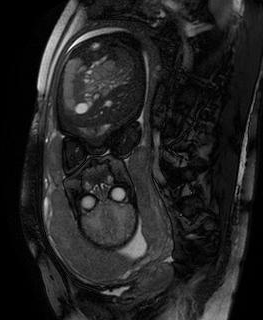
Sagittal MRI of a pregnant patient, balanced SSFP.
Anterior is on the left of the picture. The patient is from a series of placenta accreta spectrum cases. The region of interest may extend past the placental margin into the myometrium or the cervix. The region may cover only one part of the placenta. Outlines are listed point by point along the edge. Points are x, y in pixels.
- The placenta accreta region of interest takes up about 10% of the picture's area.
- It spans about 50% of the picture's height.
Position of the placenta accreta region of interest: outline (56, 134) (64, 197) (81, 238) (134, 262) (145, 257) (148, 247) (128, 164) (137, 149) (153, 144) (153, 178) (170, 216) (173, 236) (170, 252) (157, 261) (171, 268) (167, 283) (144, 289) (131, 279) (99, 287) (83, 282) (65, 266) (45, 232) (42, 202) (45, 143).